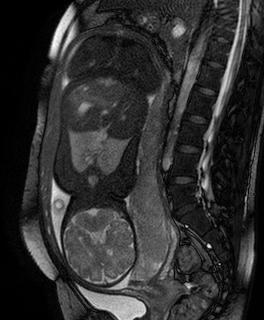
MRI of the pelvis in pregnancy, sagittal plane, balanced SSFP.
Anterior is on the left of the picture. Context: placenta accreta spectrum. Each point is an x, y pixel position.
Fetal limb: (148, 81).
Maternal vertebral body: (199, 104) and (184, 165).
Placenta: (150, 142) and (147, 236).
Fetal trunk: (82, 157).
Fetal brain: (120, 231), (84, 257) and (117, 264).
Rectum or sigmoid colon: (189, 256).